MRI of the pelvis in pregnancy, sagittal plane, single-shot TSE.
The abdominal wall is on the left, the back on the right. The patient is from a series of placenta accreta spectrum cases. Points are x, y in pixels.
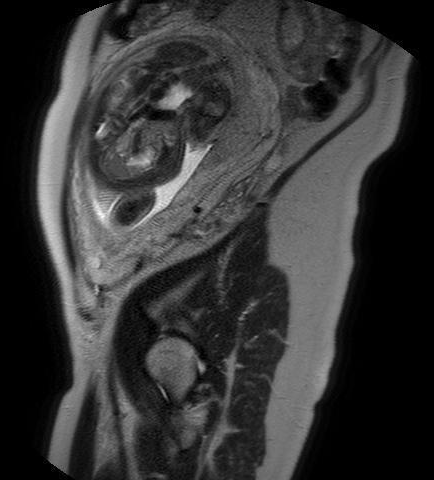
Position of the maternal bowel: (265, 35) and (315, 43).
Position of the subcutaneous fat: (364, 133), (307, 247) and (304, 348).
Position of the placenta: (205, 176).
Position of the gluteal muscle: (247, 276).